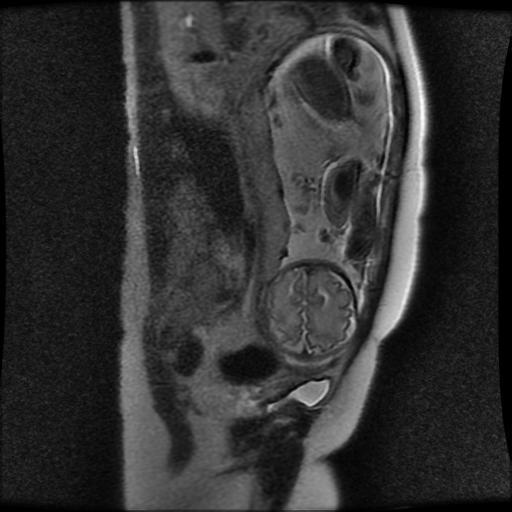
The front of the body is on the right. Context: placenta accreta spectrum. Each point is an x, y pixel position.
Sagittal MRI of a pregnant patient, single-shot turbo spin echo (ssh-TSE).
Position of the maternal bowel: (280, 29).
Position of the iliopsoas muscle: (210, 161).
Position of the placenta: (276, 231).
Position of the fetal limb: (366, 235).
Position of the fetal brain: (325, 343).
Position of the rectum or sigmoid colon: (254, 363).